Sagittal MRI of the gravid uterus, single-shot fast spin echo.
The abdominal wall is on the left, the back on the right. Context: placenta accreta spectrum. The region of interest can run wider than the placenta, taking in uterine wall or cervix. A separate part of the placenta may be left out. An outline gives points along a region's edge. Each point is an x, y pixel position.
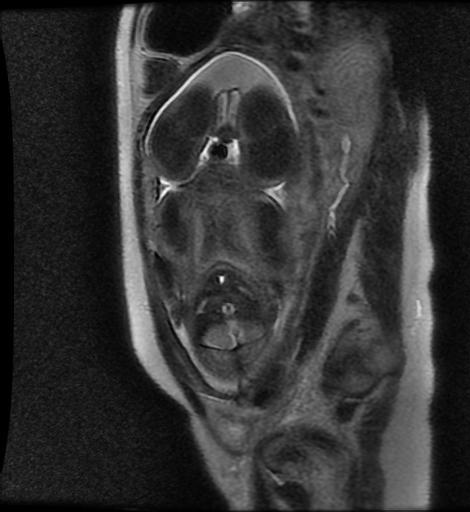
- The placental region of interest fills about 1% of the picture.
Placental region of interest: outline 306,133 313,171 315,209 309,259 286,338 285,314 292,254 290,194.